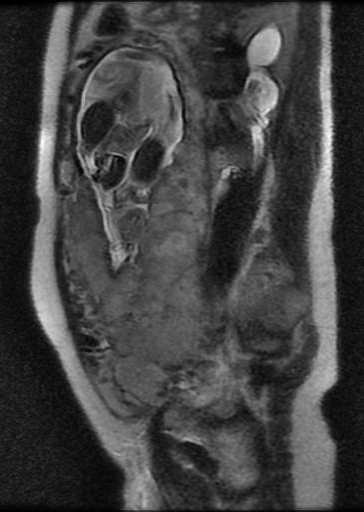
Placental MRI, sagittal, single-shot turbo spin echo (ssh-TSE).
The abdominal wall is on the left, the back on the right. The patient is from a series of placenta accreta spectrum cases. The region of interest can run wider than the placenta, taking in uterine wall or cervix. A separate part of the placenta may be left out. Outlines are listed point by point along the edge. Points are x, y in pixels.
Placenta accreta region of interest: outline 190,72 209,200 207,340 167,396 152,406 129,407 95,374 79,338 65,246 66,191 78,167 109,270 120,273 123,264 134,262 151,198 185,137.
The region fills about 14% of the picture. From top to bottom the region covers roughly 65% of the picture.